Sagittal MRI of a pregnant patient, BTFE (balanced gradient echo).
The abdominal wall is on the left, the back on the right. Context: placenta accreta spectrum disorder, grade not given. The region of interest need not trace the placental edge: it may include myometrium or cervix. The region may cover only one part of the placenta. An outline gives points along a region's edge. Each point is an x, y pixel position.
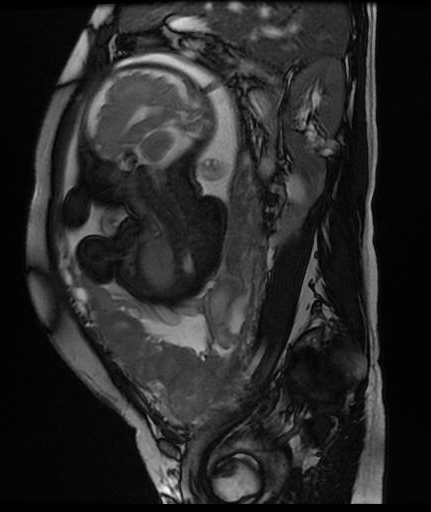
Position of the placenta accreta region of interest: outline 248,153 259,200 265,268 264,299 249,350 249,376 239,402 203,423 172,425 112,362 82,317 72,277 79,266 92,284 107,292 113,312 140,325 150,341 168,342 204,358 211,342 208,291 222,268 235,178.
Measurements: The region spans about 55% of the picture's height.